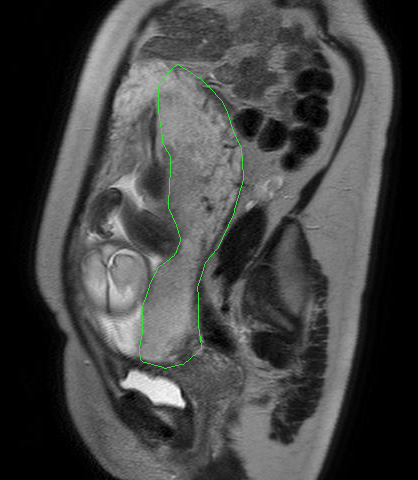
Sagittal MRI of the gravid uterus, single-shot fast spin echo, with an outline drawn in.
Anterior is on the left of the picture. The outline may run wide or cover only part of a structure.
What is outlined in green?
The placenta accreta region of interest. At its thickest the region measures about 25% of its long extent.